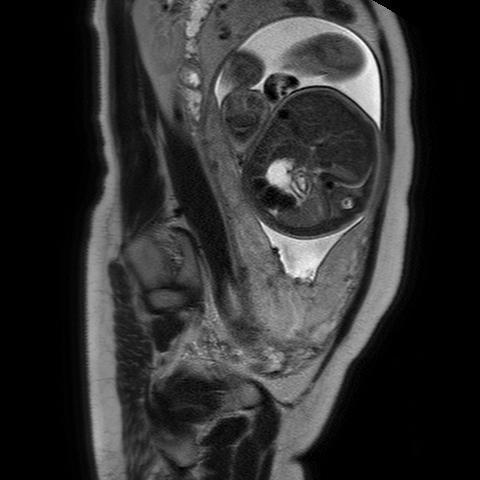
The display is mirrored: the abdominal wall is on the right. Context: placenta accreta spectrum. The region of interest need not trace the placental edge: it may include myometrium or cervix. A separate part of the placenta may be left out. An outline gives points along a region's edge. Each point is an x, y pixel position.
Sagittal MRI of a pregnant patient, single-shot turbo spin echo.
Position of the placenta accreta region of interest: outline 210,91 199,144 221,200 246,294 244,325 255,354 253,372 290,375 324,354 335,336 357,290 372,239 375,207 360,226 334,245 311,289 301,290 289,283 276,268 220,153.
The region takes up about 6% of the picture's area. From top to bottom the region covers roughly 60% of the picture.